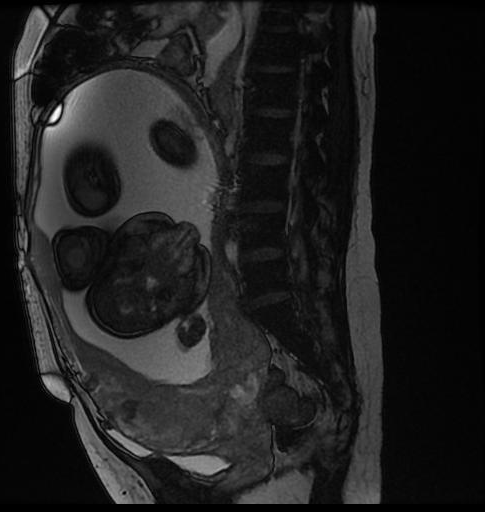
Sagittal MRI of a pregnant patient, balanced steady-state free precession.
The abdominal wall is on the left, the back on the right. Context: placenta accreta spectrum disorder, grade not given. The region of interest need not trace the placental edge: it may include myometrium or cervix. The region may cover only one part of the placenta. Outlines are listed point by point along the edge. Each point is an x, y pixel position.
{"region of interest for placenta accreta": "outline 30,225 46,241 75,337 171,386 197,384 213,370 207,298 219,244 246,316 271,351 263,399 270,434 260,455 228,460 217,453 158,451 108,424 70,373 57,342 32,274"}
The region fills about 9% of the picture. From top to bottom the region covers roughly 45% of the picture.